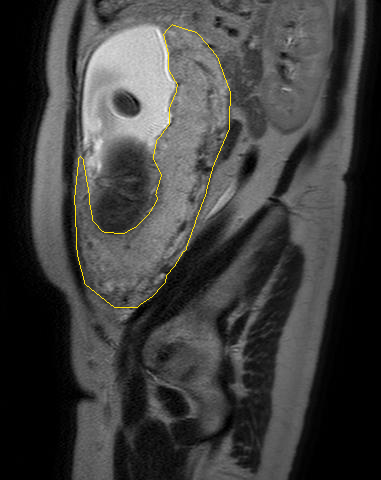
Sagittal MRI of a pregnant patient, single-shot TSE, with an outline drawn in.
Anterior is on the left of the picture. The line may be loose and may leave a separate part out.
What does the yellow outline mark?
The placental region of interest. It takes up about 9% of the picture's area. From top to bottom the region covers roughly 60% of the picture.